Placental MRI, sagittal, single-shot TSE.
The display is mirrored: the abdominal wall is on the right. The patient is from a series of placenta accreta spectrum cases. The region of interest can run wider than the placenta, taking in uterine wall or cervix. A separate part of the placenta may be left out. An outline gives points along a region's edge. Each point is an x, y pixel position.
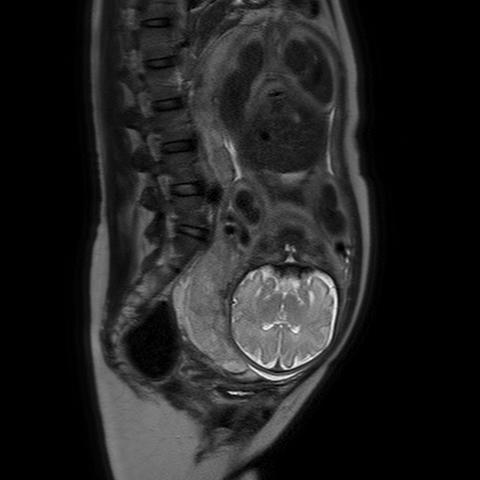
Position of the placental region of interest: outline 241,26 234,27 204,52 191,94 220,205 202,257 182,277 176,312 189,353 178,370 191,382 211,385 239,385 259,379 245,367 229,342 222,312 236,262 223,224 233,172 211,100 213,86 240,37.
From top to bottom the region covers roughly 75% of the picture. It fills about 5% of the picture.